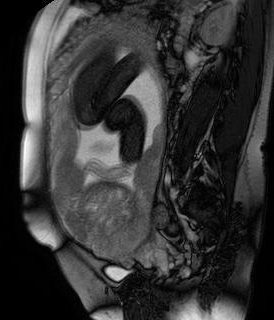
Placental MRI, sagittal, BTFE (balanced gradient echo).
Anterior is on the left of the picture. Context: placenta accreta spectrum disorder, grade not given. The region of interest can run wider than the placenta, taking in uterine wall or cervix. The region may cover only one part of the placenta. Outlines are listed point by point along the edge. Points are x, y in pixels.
The region of interest for placenta accreta takes up about 7% of the picture's area. From top to bottom the region covers roughly 45% of the picture.
Position of the region of interest for placenta accreta: outline 68,113 75,134 75,150 70,160 81,173 74,213 85,231 104,238 126,232 134,225 138,214 138,166 153,144 155,128 159,124 164,126 164,150 150,211 153,235 132,257 97,257 74,238 55,205 49,187 49,163 55,140.